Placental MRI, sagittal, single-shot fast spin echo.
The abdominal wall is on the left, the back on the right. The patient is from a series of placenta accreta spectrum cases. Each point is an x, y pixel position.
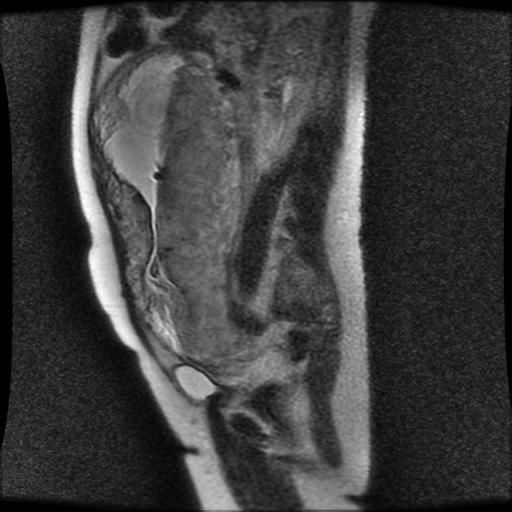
Paraspinal muscle: (334, 88).
Placenta: (175, 174) and (228, 209).
Hip bone: (308, 247).
Iliopsoas muscle: (248, 262).
Hip or thigh muscle: (238, 446).